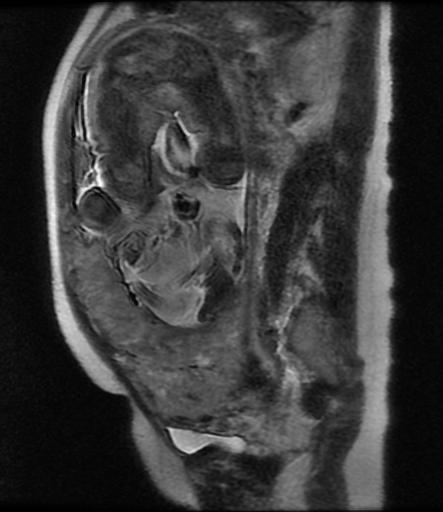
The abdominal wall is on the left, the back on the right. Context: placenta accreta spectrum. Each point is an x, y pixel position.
MRI of the pelvis in pregnancy, sagittal plane, single-shot TSE.
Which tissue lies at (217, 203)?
Amniotic fluid.
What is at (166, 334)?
Placenta.
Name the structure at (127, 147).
Fetal trunk.
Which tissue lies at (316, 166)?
Paraspinal muscle.